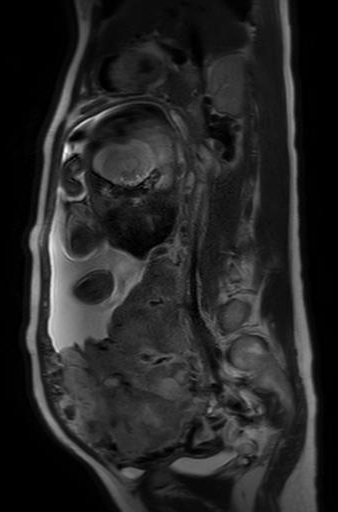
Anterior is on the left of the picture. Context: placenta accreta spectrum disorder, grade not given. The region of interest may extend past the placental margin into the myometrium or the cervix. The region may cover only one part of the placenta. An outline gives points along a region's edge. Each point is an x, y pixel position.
Sagittal MRI of a pregnant patient, single-shot turbo spin echo.
At its thickest the placental region of interest measures about 60% of its long extent.
Placental region of interest: outline 176,245 190,256 192,320 205,361 228,397 228,422 211,451 149,468 118,468 67,424 48,395 43,347 63,356 72,348 80,351 88,337 98,345 160,250.